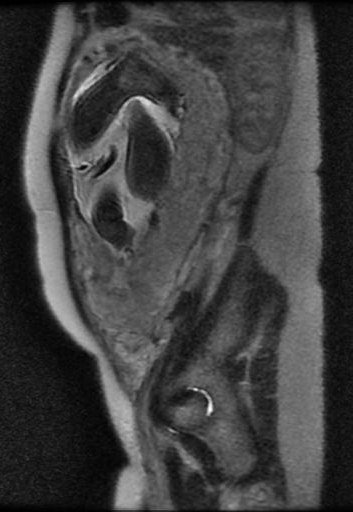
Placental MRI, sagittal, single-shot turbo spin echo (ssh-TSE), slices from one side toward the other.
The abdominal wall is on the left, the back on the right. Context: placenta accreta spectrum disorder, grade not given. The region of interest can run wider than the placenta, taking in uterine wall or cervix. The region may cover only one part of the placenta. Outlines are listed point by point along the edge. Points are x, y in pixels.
Image 1: region of interest for placenta accreta, outline (161, 45) (208, 61) (225, 91) (234, 133) (218, 195) (173, 290) (164, 338) (132, 355) (102, 335) (78, 295) (69, 200) (90, 236) (116, 260) (127, 257) (150, 226) (172, 180) (183, 118) (183, 92) (149, 50).
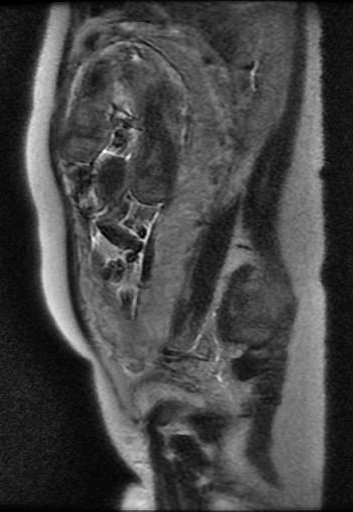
Image 2: region of interest, outline (180, 23) (211, 48) (227, 69) (231, 100) (228, 166) (184, 292) (177, 332) (164, 357) (147, 360) (108, 345) (88, 316) (77, 278) (75, 208) (84, 225) (90, 269) (122, 320) (132, 323) (161, 213) (181, 169) (189, 118) (185, 78) (158, 48) (130, 32).
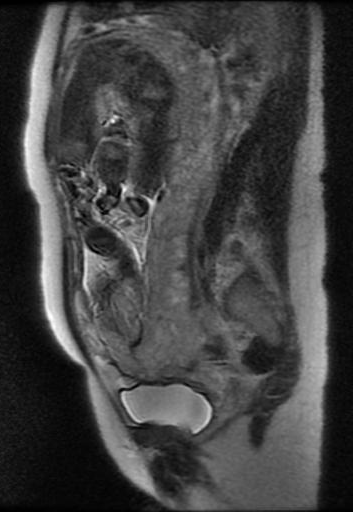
Image 3: region of interest, outline (183, 186) (200, 189) (189, 267) (206, 328) (206, 356) (186, 374) (133, 380) (115, 364) (144, 340) (148, 241) (165, 191).
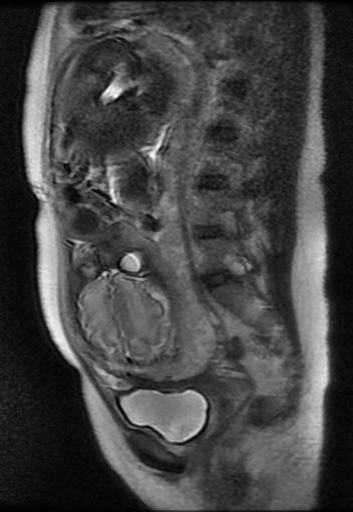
Image 4: region of interest, outline (164, 167) (177, 180) (184, 235) (199, 291) (226, 334) (223, 364) (244, 370) (253, 387) (239, 410) (222, 417) (216, 396) (202, 383) (167, 384) (141, 378) (163, 372) (177, 354) (179, 330) (162, 246).
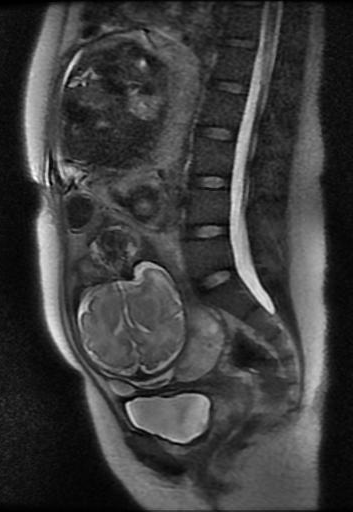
Image 5: region of interest, outline (152, 31) (174, 41) (194, 62) (198, 90) (181, 173) (181, 274) (199, 301) (219, 313) (224, 327) (220, 356) (210, 378) (191, 387) (177, 389) (171, 389) (171, 386) (189, 338) (189, 311) (179, 281) (150, 239) (157, 232) (174, 224) (179, 206) (179, 175) (162, 160) (174, 74).
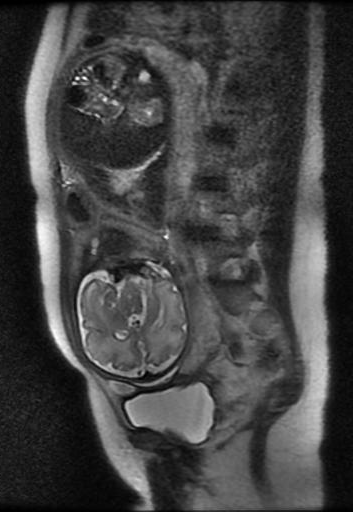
Image 6: region of interest, outline (152, 38) (188, 60) (199, 93) (196, 118) (201, 152) (187, 203) (185, 235) (217, 333) (213, 356) (195, 374) (178, 375) (195, 339) (190, 306) (173, 244) (178, 114) (173, 83) (157, 66).
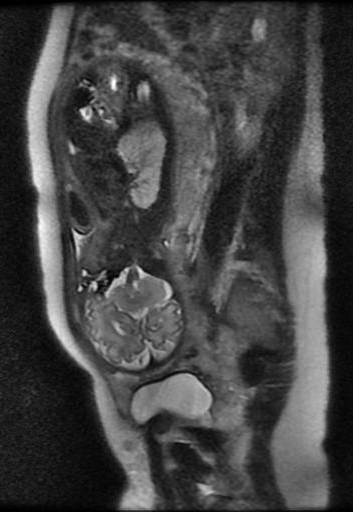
Image 7: region of interest, outline (149, 54) (172, 58) (196, 72) (209, 100) (217, 133) (218, 167) (206, 204) (192, 270) (192, 278) (209, 311) (205, 334) (194, 355) (176, 363) (187, 338) (184, 302) (173, 276) (167, 245) (174, 214) (179, 160) (177, 118) (163, 83) (148, 69) (141, 56).
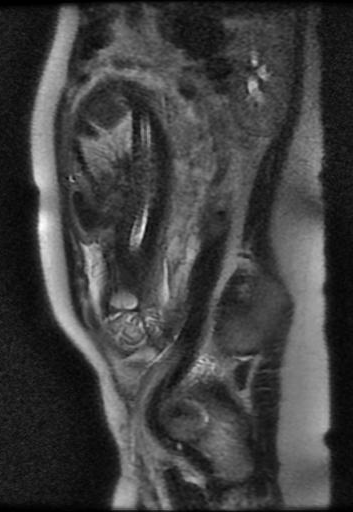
Image 8: region of interest, outline (122, 63) (145, 64) (181, 76) (204, 103) (215, 171) (193, 221) (190, 267) (178, 306) (167, 247) (176, 166) (170, 126) (156, 95) (120, 74).